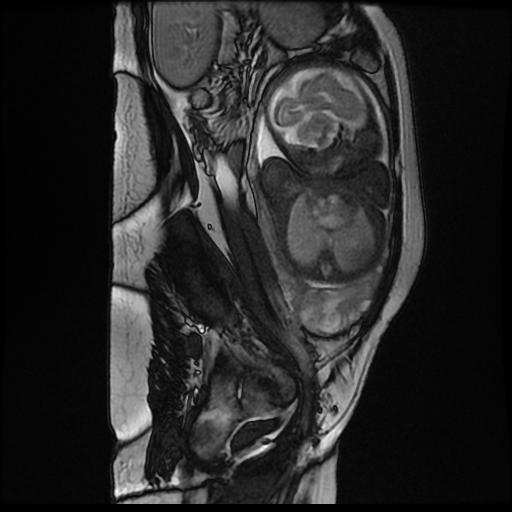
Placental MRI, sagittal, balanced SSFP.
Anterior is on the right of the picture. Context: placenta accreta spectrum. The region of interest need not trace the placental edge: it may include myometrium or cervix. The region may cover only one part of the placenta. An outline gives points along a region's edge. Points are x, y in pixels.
Placenta accreta region of interest: outline 383,271 354,285 320,290 295,279 293,311 301,325 311,333 342,329 365,311 378,290.
The region fills about 1% of the picture. It is at most about 45% as thick as it is long.